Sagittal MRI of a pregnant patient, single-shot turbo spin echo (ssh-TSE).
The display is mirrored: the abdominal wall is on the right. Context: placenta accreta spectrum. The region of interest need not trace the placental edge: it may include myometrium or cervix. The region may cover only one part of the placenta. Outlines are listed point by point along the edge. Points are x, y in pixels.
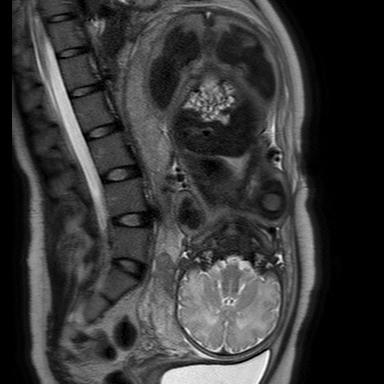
Region of interest for placenta accreta: outline 171,15 159,15 140,31 129,54 124,85 129,125 150,179 158,225 150,275 138,305 141,337 126,360 126,376 133,382 159,364 196,357 173,317 170,292 178,240 169,190 162,183 169,147 147,106 143,82 150,48.
- The region takes up about 6% of the picture's area.